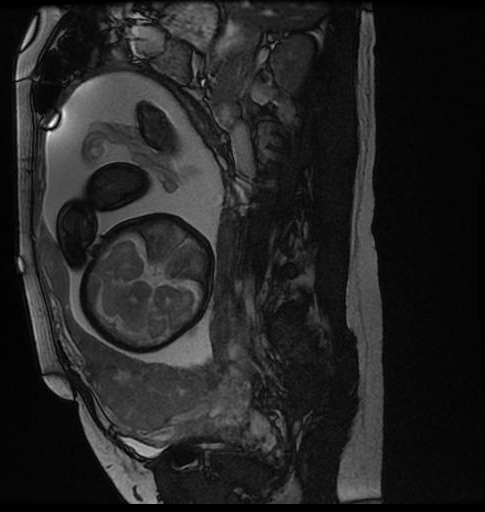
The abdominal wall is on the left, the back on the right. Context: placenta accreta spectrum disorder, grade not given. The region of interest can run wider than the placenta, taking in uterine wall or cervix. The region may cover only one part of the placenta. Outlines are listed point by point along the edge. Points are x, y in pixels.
Sagittal MRI of the gravid uterus, balanced steady-state free precession.
The placenta accreta region of interest spans about 45% of the picture's height.
Placenta accreta region of interest: outline 227,209 238,213 231,296 234,325 249,355 247,416 234,437 215,442 151,446 126,437 64,356 40,265 41,221 69,272 69,312 85,333 145,363 205,372 216,356 210,327.